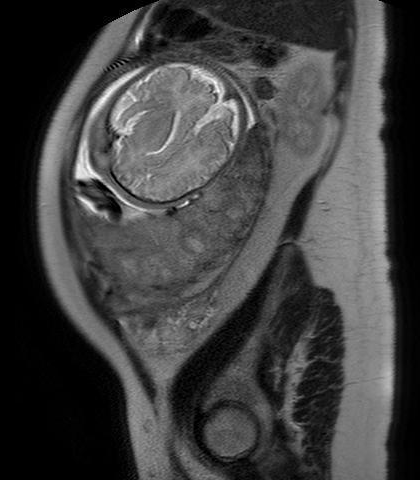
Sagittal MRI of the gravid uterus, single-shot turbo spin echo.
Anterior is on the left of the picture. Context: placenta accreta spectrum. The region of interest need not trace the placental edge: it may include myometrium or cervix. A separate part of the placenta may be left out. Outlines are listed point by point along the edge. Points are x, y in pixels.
{"region of interest for placenta accreta": "outline (258, 123) (267, 139) (263, 198) (232, 263) (212, 286) (186, 302) (167, 307) (133, 305) (102, 274) (79, 221) (81, 209) (103, 222) (139, 223) (168, 216) (200, 198) (222, 178) (241, 158) (247, 136)"}
At its thickest the region measures about 40% of its long extent. From top to bottom the region covers roughly 40% of the picture.